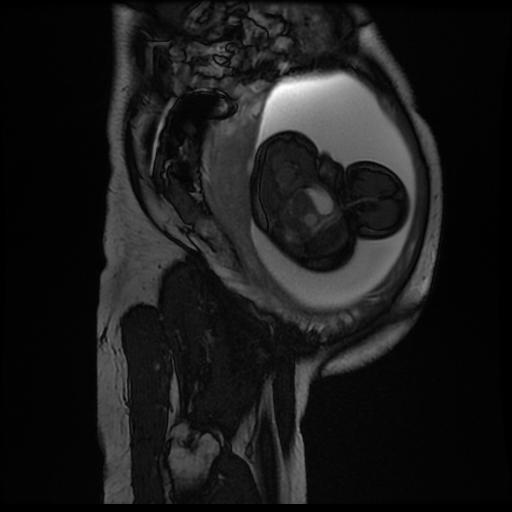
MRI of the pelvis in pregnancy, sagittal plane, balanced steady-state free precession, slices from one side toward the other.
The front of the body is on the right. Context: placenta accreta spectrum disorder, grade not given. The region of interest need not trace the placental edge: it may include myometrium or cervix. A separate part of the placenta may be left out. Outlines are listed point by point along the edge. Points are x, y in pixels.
Image 1: region of interest for placenta accreta, outline 266,80 236,88 236,103 229,115 210,121 200,158 202,189 216,224 241,251 245,276 263,307 277,317 313,329 331,314 305,311 289,301 260,263 250,237 248,158.
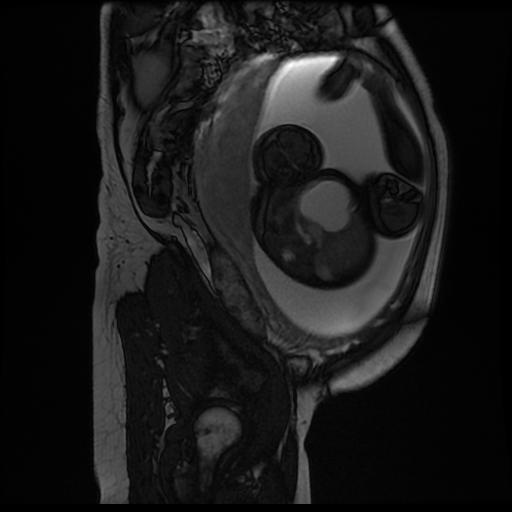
Image 2: region of interest, outline 265,53 236,60 201,108 195,132 195,198 217,244 240,271 268,323 270,344 279,352 322,362 360,340 313,335 295,328 269,298 250,251 247,144 275,66 275,54.
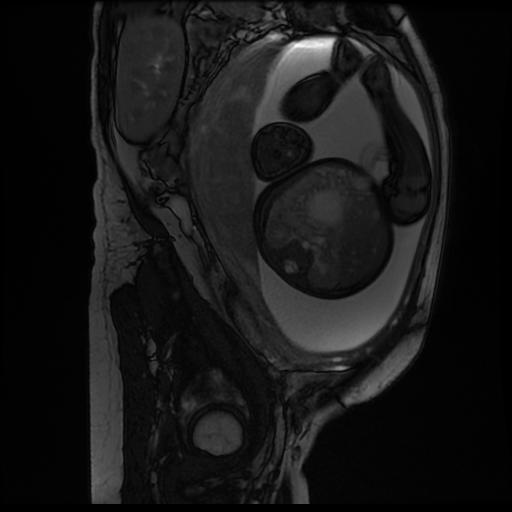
Image 3: region of interest, outline 274,33 233,48 190,107 184,168 191,198 224,271 267,345 285,363 300,369 342,370 348,367 349,358 341,354 294,348 274,328 258,298 249,207 250,165 244,138 251,109 280,46 281,39.
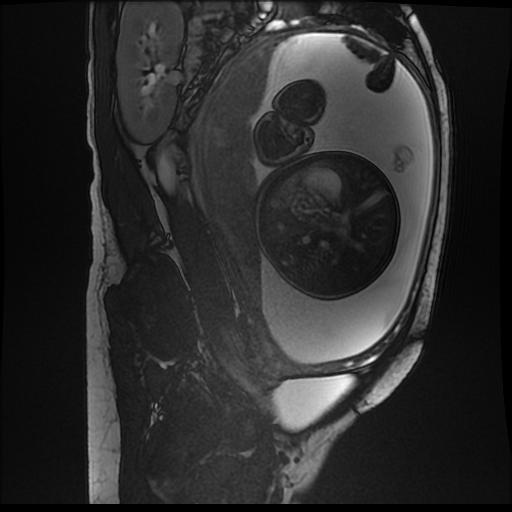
Image 4: region of interest, outline 268,35 257,36 238,51 212,82 187,133 196,203 230,291 249,367 259,380 300,375 274,345 263,322 258,248 249,218 256,186 249,172 245,122 262,87 271,45.
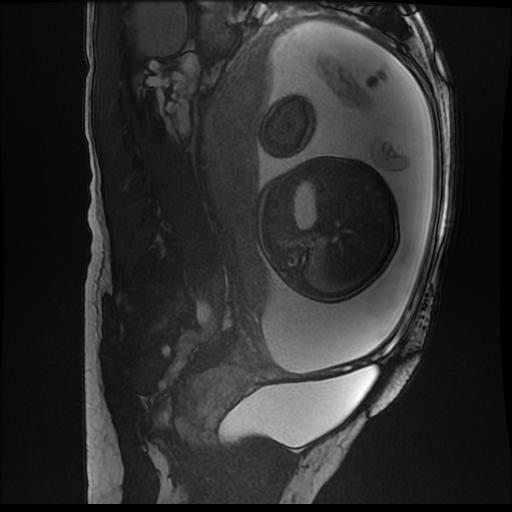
Image 5: region of interest, outline 292,17 260,27 238,45 205,101 199,164 226,271 223,320 173,381 179,428 214,428 253,389 287,376 273,362 261,327 267,270 251,226 254,125 270,88 265,59 273,38 299,18.
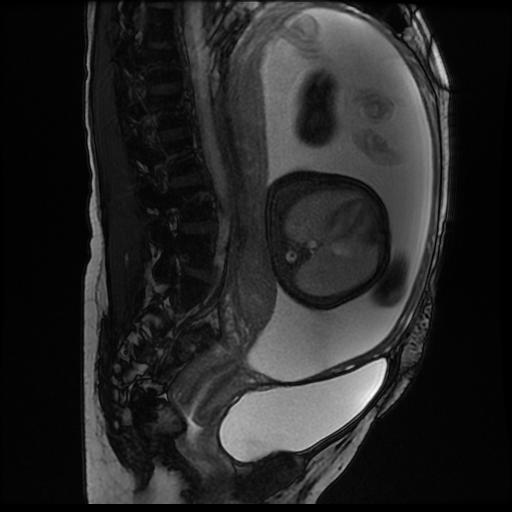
Image 6: region of interest, outline 299,3 262,6 235,40 222,75 216,101 218,130 232,191 232,235 221,293 223,337 194,358 171,389 175,405 188,420 204,423 230,397 269,382 249,371 242,358 267,321 276,294 263,244 265,127 258,56 260,45 276,25 305,5.
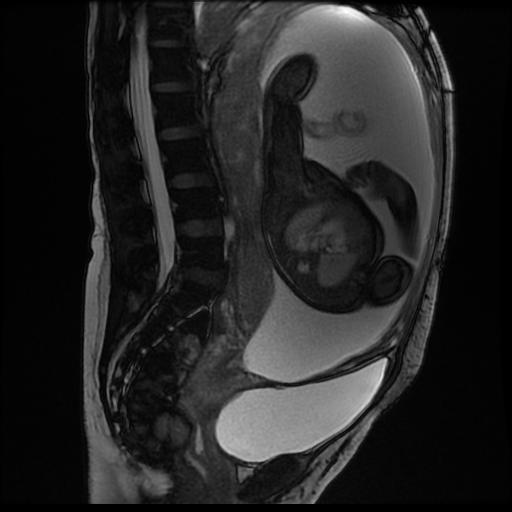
Image 7: region of interest, outline 269,8 251,10 231,30 210,110 213,145 224,173 235,238 206,340 180,385 180,404 190,413 207,412 235,392 260,384 245,373 239,356 272,295 272,270 257,224 261,109 256,61 279,15.
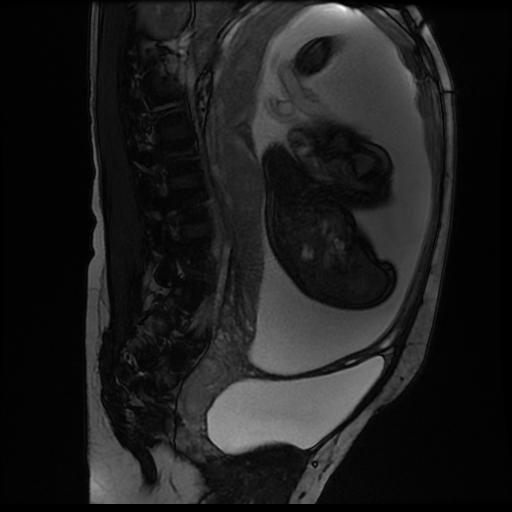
Image 8: region of interest, outline 280,7 253,7 227,22 218,33 205,148 232,259 217,326 179,390 179,412 187,416 209,403 244,367 261,261 261,172 249,134 250,100 262,50 272,31 292,12.
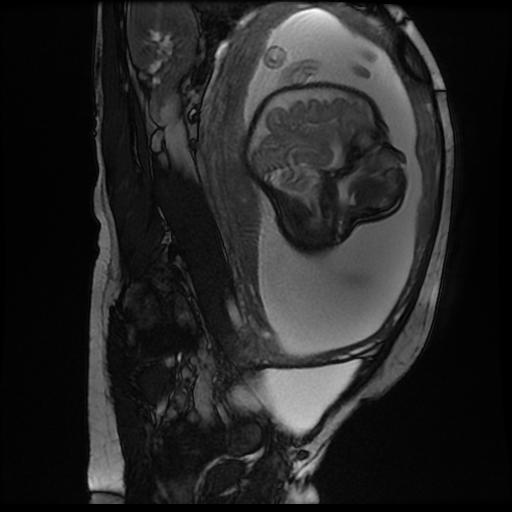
Image 9: region of interest, outline 286,5 242,13 214,50 196,166 225,242 245,347 254,359 275,366 287,362 263,316 256,277 258,202 239,163 238,144 248,80 268,31 294,9.
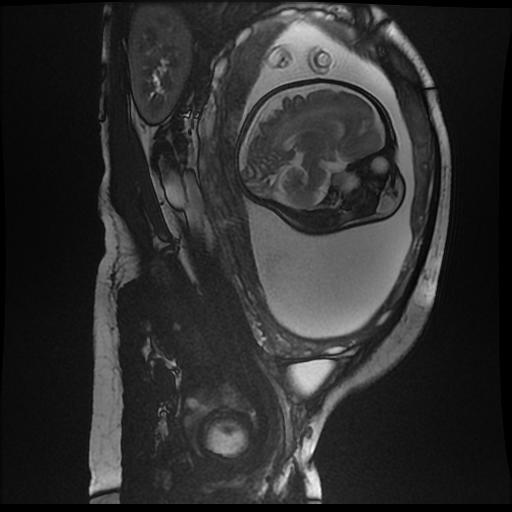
Image 10: region of interest, outline 292,8 275,11 241,30 213,57 197,130 196,163 209,222 250,327 269,353 299,357 339,352 356,345 358,336 308,339 294,336 274,322 256,279 231,162 231,137 243,101 258,74 263,51 289,21.
The region is largest on image 5.